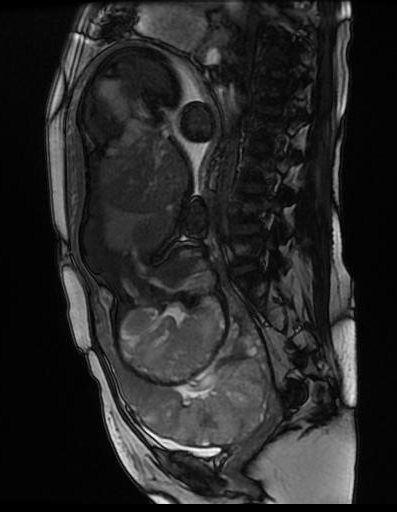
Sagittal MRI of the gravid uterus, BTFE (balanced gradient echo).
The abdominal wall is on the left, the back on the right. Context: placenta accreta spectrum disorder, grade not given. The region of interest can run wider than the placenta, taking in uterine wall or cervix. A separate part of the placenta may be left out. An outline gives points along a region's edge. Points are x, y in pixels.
- The placenta accreta region of interest fills about 6% of the picture.
Placenta accreta region of interest: outline 231,290 261,334 281,415 265,440 253,447 239,443 183,445 162,438 148,429 123,399 97,332 96,307 99,303 106,312 110,341 126,370 146,383 176,392 186,405 210,395 218,363 234,343 238,325 229,299.